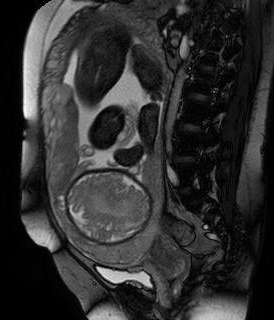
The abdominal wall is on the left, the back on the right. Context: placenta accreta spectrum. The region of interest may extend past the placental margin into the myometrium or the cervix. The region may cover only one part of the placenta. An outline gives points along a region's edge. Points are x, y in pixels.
Sagittal MRI of a pregnant patient, balanced turbo field echo.
- From top to bottom the placental region of interest covers roughly 55% of the picture.
Position of the placental region of interest: outline 69,95 77,112 76,165 59,194 64,220 87,244 122,244 139,235 148,226 154,208 152,190 143,179 144,166 162,134 163,208 159,222 163,234 188,257 188,265 177,274 160,276 148,268 105,266 81,254 62,231 47,186 47,167 51,140.